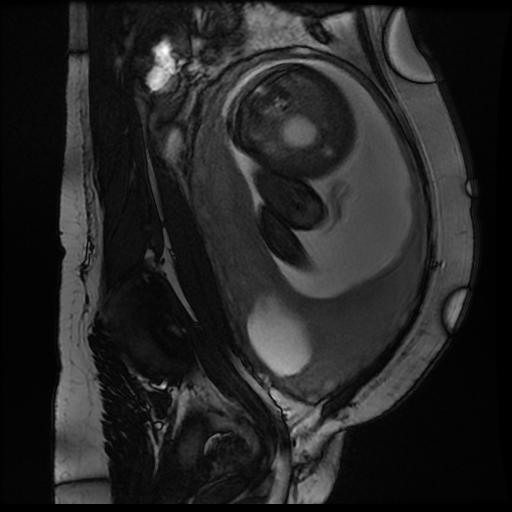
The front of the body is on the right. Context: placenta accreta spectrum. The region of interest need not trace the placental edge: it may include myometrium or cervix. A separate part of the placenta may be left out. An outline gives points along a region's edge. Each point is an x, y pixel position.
Placental MRI, sagittal, balanced SSFP.
Region of interest for placenta accreta: outline 215,112 203,117 195,149 193,186 200,231 249,361 276,387 299,398 318,400 347,383 381,351 404,318 423,271 428,236 422,189 406,244 384,273 338,297 303,298 282,292 283,304 306,325 312,355 295,375 276,377 252,349 249,315 259,294 282,287 282,274 260,242 249,191 224,143 222,120.
- From top to bottom the region covers roughly 55% of the picture.
- It fills about 8% of the picture.